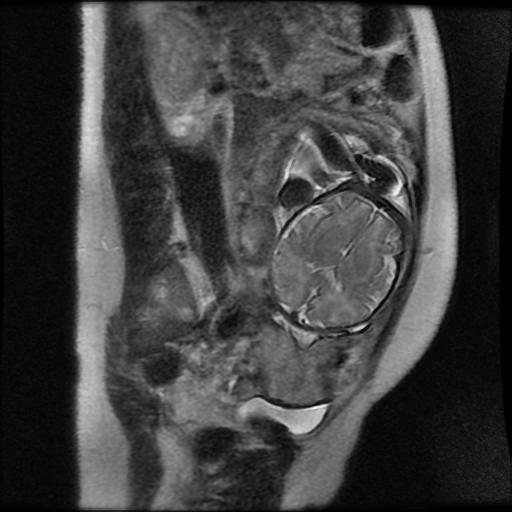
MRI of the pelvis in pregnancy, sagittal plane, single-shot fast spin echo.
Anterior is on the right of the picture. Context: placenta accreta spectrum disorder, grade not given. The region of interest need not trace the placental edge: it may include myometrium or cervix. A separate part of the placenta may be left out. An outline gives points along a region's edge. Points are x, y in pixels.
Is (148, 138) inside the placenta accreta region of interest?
No, it is outside.
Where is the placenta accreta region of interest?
Placenta accreta region of interest: outline (282, 135) (257, 155) (243, 203) (241, 294) (251, 323) (256, 386) (270, 401) (294, 407) (316, 404) (335, 393) (386, 311) (368, 328) (315, 339) (299, 348) (273, 321) (261, 257) (272, 234) (268, 209) (287, 150).